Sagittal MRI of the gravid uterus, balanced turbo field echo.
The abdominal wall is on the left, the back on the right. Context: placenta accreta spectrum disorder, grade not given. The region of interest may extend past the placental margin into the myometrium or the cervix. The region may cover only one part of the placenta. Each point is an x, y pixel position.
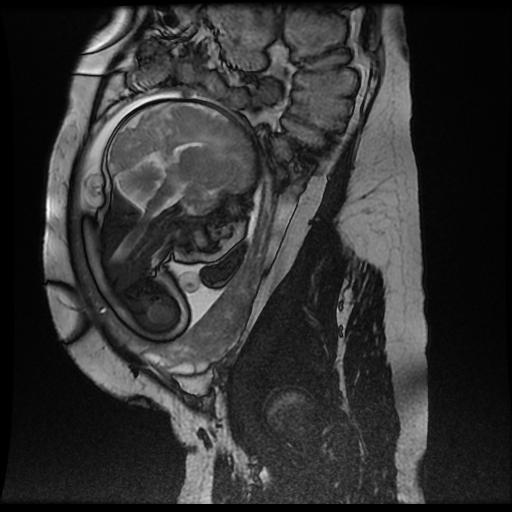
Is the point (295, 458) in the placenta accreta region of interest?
No.
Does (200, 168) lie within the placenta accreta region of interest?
No, it lies outside the region.
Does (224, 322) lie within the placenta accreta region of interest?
Yes, it lies within the region.